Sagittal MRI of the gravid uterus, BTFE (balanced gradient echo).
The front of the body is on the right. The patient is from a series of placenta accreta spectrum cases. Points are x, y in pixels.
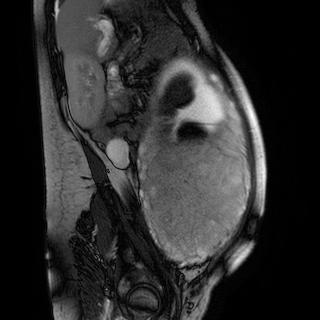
Position of the maternal bowel: (165, 41).
Position of the maternal kidney: (79, 105).
Position of the placenta: (164, 168) and (190, 193).
Position of the paraspinal muscle: (75, 195).
Position of the iliopsoas muscle: (106, 200) and (156, 265).